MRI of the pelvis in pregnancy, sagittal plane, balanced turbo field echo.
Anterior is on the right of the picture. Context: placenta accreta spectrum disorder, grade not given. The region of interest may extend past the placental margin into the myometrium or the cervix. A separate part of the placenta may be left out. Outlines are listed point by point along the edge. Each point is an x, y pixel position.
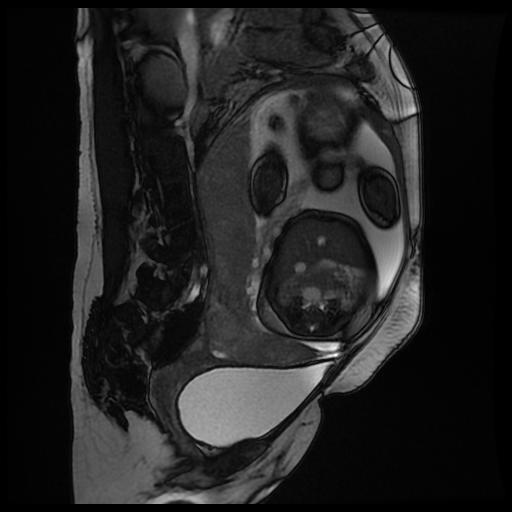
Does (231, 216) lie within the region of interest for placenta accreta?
Yes.
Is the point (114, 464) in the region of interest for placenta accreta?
No.
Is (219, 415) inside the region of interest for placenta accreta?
No, it is outside.
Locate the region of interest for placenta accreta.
Region of interest for placenta accreta: outline (243, 112) (212, 142) (198, 169) (210, 289) (185, 355) (150, 378) (148, 395) (163, 403) (214, 368) (291, 366) (320, 356) (302, 341) (266, 335) (244, 296) (256, 218) (246, 166) (249, 114).